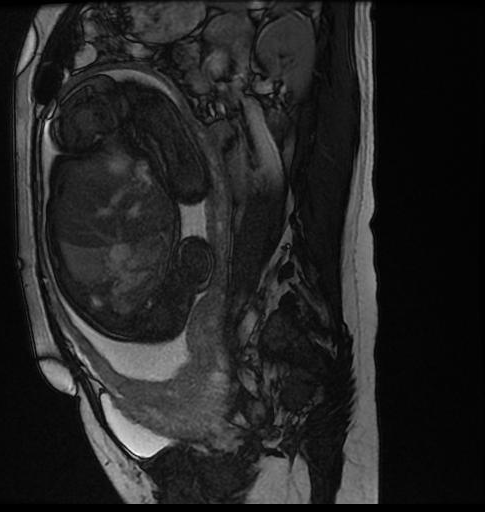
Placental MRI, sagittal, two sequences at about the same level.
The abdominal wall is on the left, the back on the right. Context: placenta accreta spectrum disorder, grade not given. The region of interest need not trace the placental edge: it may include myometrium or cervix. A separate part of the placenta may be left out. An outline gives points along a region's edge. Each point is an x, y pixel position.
Image 1, BTFE (balanced gradient echo): placenta accreta region of interest, outline 213,286 226,294 224,347 231,368 228,407 208,435 188,439 158,434 122,414 70,352 70,341 84,340 117,375 130,381 171,383 194,356 188,343 189,322 196,303.
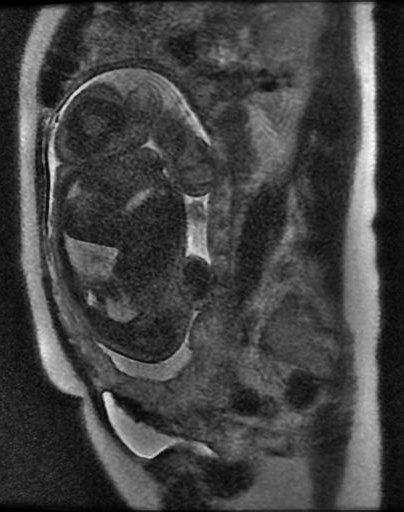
Image 2, single-shot TSE: region of interest, outline 223,186 229,192 226,243 229,405 224,429 209,438 138,423 113,393 98,389 80,356 54,293 54,272 86,333 112,359 133,376 152,381 171,379 192,362 193,330 208,298 215,258 214,204.